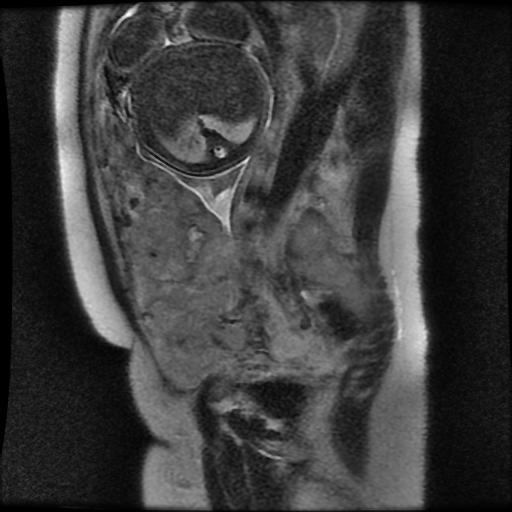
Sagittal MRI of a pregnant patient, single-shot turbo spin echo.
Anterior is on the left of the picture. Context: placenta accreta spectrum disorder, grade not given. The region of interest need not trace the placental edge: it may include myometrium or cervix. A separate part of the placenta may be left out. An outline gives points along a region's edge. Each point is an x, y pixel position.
- The placenta accreta region of interest fills about 8% of the picture.
- It spans about 45% of the picture's height.
Position of the placenta accreta region of interest: outline 278,116 257,230 264,312 258,331 233,352 169,349 155,339 128,273 121,222 133,164 152,164 233,236 235,195.